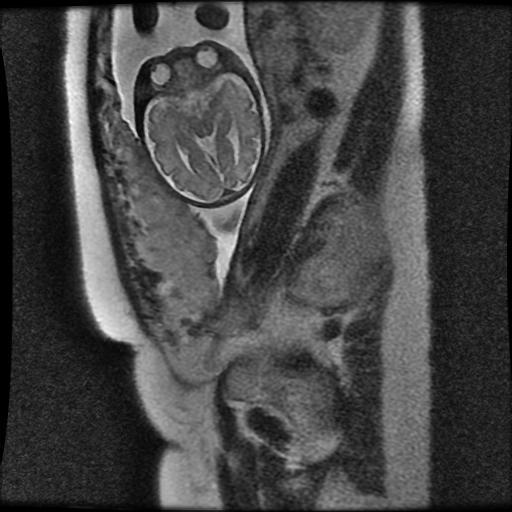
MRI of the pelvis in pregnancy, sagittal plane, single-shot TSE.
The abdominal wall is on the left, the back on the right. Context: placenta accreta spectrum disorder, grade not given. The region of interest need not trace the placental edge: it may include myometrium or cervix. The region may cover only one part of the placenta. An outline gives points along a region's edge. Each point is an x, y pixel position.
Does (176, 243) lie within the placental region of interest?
Yes, it lies within the region.
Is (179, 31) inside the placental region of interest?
No.
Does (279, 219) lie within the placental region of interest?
No.
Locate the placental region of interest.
Placental region of interest: outline 113,100 116,122 156,180 211,234 218,301 209,322 181,339 158,331 131,277 105,164.